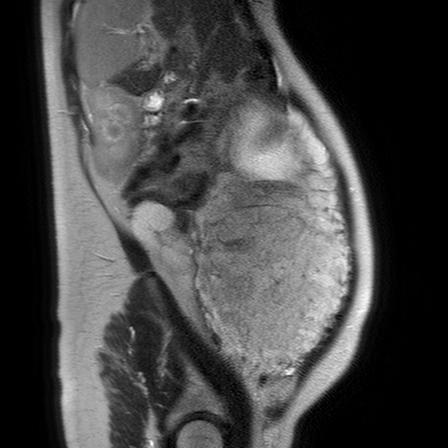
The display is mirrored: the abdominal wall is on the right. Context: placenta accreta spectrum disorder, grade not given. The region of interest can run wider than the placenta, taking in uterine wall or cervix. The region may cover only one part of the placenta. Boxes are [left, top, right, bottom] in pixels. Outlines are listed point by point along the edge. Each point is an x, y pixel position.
Sagittal MRI of the gravid uterus, single-shot fast spin echo, slices from one side toward the other.
Image 1: placental region of interest, box [193, 203, 350, 369].
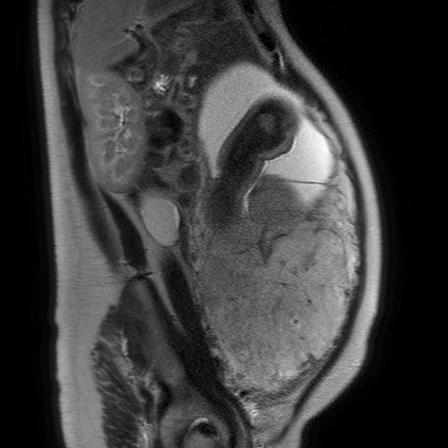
Image 2: region of interest, box [191, 209, 355, 403].
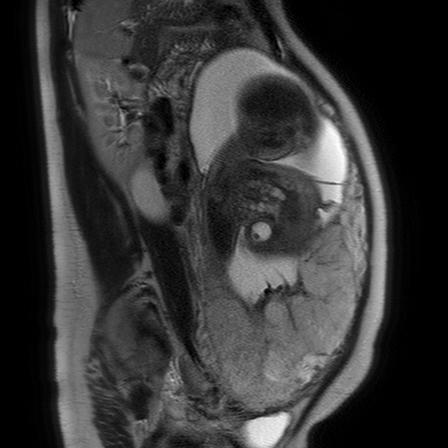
Image 3: region of interest, outline 336,223 304,248 303,286 268,298 263,309 247,310 222,278 201,264 198,361 221,397 254,418 306,392 341,349 358,299 352,258.
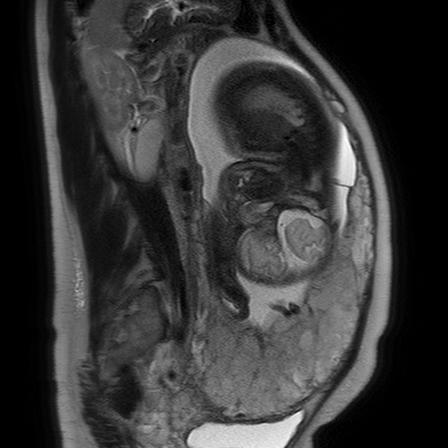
Image 4: region of interest, outline 348,250 309,284 302,310 284,316 263,335 229,316 204,276 189,360 193,381 212,410 237,419 278,414 319,390 347,347 362,306 362,273.
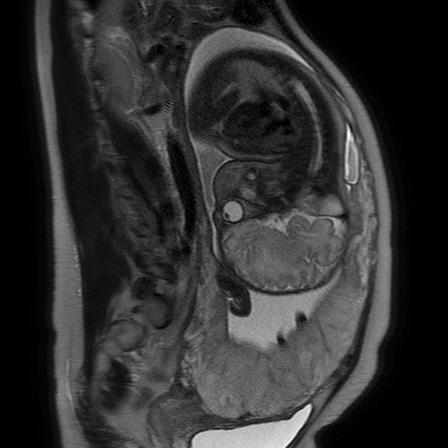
Image 5: region of interest, outline 369,173 350,194 352,228 340,278 307,325 270,354 227,341 225,299 214,265 201,249 179,382 152,406 153,436 167,443 189,433 280,420 324,386 347,353 370,279 377,231.
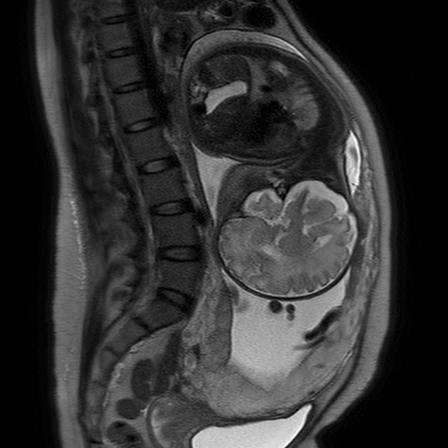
Image 6: region of interest, outline 364,186 357,188 356,193 362,230 346,309 323,340 271,394 256,391 238,376 221,370 228,353 230,299 219,270 207,258 202,268 199,300 182,335 178,391 152,403 150,418 156,437 178,438 204,424 278,416 314,400 330,386 355,345 380,256 374,197.
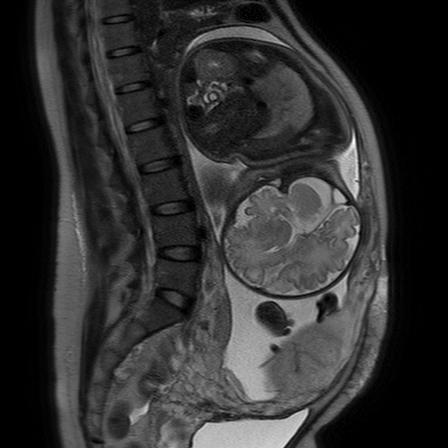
Image 7: region of interest, outline 353,277 348,298 340,310 282,343 267,364 265,374 268,383 279,389 276,395 243,404 268,416 305,407 341,373 360,335 366,312.
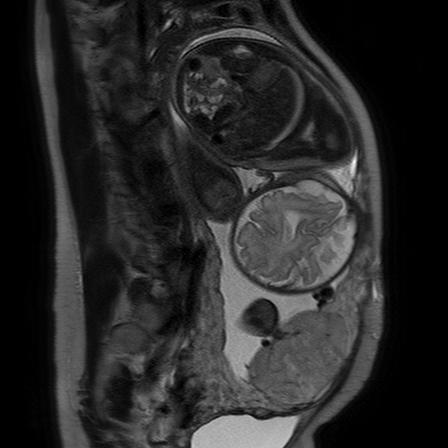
Image 8: region of interest, box [249, 311, 359, 409].
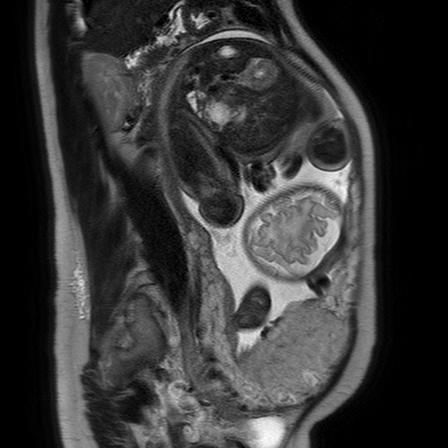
Image 9: region of interest, box [239, 300, 348, 402].
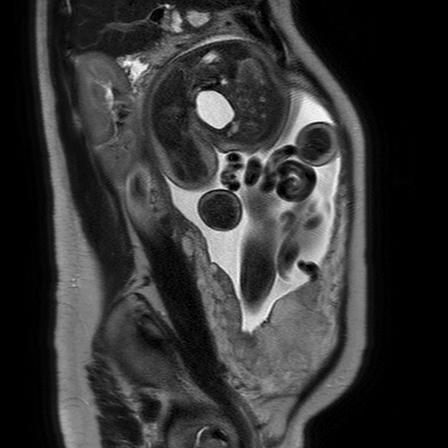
Image 10: region of interest, outline 203,262 197,263 194,278 230,380 248,395 292,391 333,349 336,323 322,288 309,283 286,295 266,325 244,337 227,277.